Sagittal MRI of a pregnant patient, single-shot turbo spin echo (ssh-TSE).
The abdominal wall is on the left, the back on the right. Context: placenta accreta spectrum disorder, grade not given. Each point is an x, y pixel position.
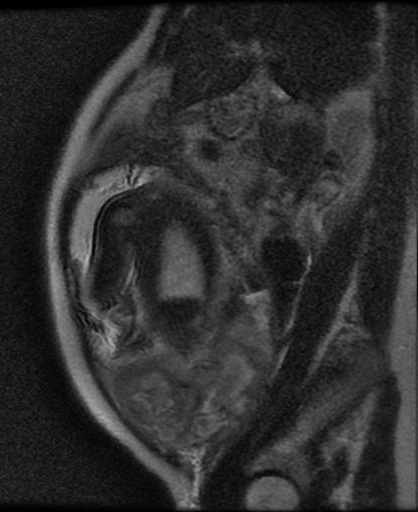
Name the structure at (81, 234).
Amniotic fluid.
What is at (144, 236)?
Fetal trunk.
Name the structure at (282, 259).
Maternal bowel.
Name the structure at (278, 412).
Iliopsoas muscle.
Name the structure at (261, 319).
Placenta.